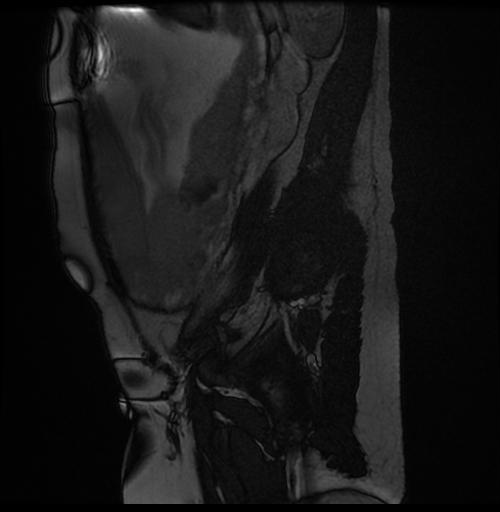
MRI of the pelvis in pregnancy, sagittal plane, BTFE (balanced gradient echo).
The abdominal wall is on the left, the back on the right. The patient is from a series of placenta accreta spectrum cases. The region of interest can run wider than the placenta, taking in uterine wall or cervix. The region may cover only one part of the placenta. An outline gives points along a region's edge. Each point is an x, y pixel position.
Position of the placental region of interest: outline 258,36 267,41 265,73 238,203 219,262 195,298 181,309 169,312 132,301 114,272 98,217 90,156 92,101 96,93 132,166 147,213 166,186 181,193 190,161 190,137 197,122.
- The region fills about 9% of the picture.